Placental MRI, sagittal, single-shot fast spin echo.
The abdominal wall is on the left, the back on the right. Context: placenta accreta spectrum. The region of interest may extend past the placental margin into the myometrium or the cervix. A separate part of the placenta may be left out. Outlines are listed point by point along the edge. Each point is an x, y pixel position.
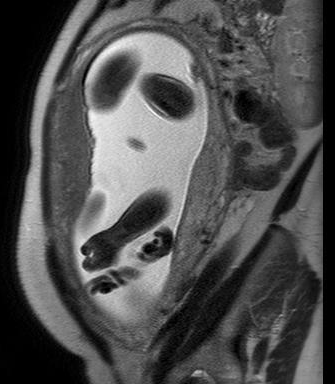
Placental region of interest: outline 216,136 230,140 232,173 227,200 211,242 185,281 173,291 167,288 167,283 191,173 202,150.
- The region is at most about 25% as thick as it is long.
- It spans about 40% of the picture's height.